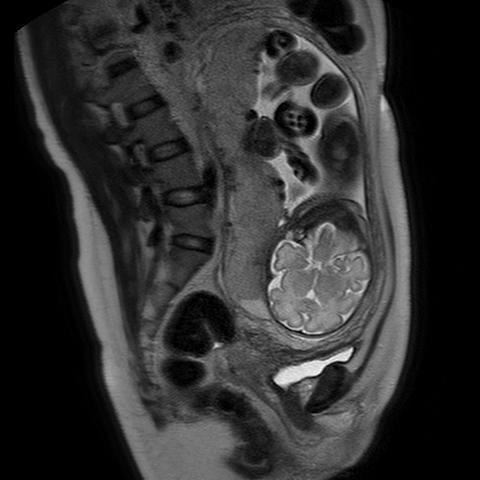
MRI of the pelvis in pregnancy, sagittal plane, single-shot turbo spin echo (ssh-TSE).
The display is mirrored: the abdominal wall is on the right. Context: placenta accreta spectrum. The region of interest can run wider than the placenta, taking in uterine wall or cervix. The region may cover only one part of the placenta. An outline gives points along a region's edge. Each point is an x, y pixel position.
Position of the region of interest for placenta accreta: outline 259,16 208,30 193,44 184,65 186,94 220,162 227,188 218,285 235,307 269,323 261,279 269,239 283,205 283,183 270,166 241,146 243,114 256,93 256,65 264,33.
Measurements: The region spans about 65% of the picture's height.